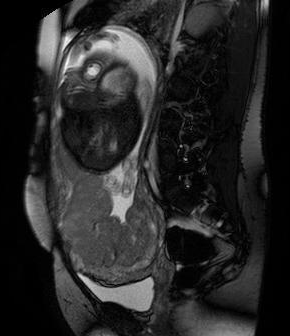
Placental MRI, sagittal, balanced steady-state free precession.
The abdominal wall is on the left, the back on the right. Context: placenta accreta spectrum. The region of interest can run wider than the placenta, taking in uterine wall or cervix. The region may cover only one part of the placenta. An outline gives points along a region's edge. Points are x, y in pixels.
Position of the placenta accreta region of interest: outline 56,118 68,159 79,170 100,179 108,197 101,216 105,221 118,220 125,226 143,166 161,208 162,254 171,268 169,275 161,280 149,275 135,282 107,285 73,268 57,237 52,170.
- From top to bottom the region covers roughly 50% of the picture.